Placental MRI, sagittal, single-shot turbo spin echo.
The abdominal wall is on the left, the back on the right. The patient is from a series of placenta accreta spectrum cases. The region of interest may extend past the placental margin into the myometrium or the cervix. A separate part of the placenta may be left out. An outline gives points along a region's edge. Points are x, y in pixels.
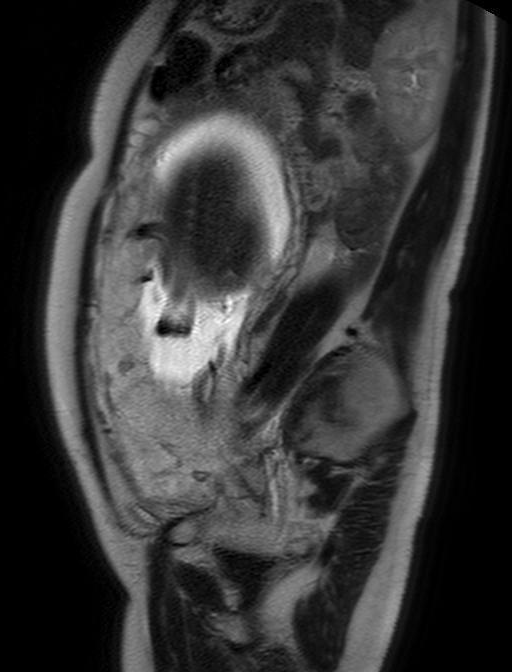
The placental region of interest spans about 50% of the picture's height. At its thickest the region measures about 30% of its long extent.
Position of the placental region of interest: outline 135,172 141,191 132,328 141,364 203,418 232,368 226,476 217,501 203,510 169,508 141,497 123,471 98,410 92,353 95,240 110,202.